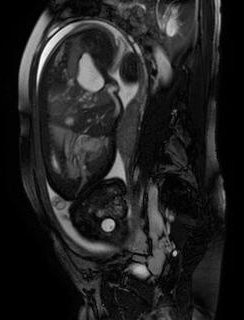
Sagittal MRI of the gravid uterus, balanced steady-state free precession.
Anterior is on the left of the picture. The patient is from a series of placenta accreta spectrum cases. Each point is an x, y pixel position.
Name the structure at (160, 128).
Iliopsoas muscle.
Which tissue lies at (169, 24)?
Maternal kidney.
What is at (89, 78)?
Fetal trunk.
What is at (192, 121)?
Paraspinal muscle.
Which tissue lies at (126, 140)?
Placenta.